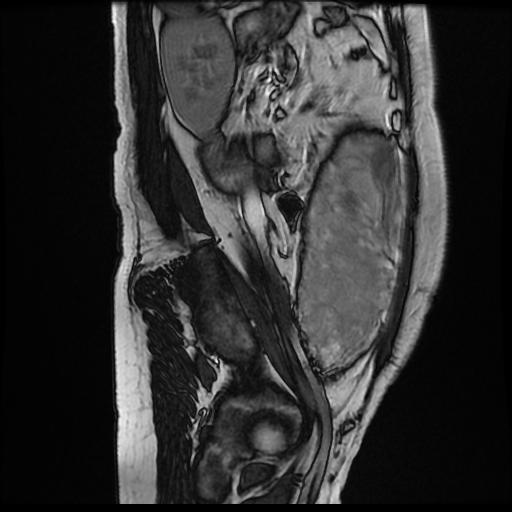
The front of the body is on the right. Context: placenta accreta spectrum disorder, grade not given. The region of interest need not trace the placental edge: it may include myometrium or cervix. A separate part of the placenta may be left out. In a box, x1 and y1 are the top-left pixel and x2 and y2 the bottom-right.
Placental MRI, sagittal, balanced steady-state free precession.
The placental region of interest spans about 45% of the picture's height.
{"placental region of interest": "box x1=298 y1=136 x2=393 y2=375"}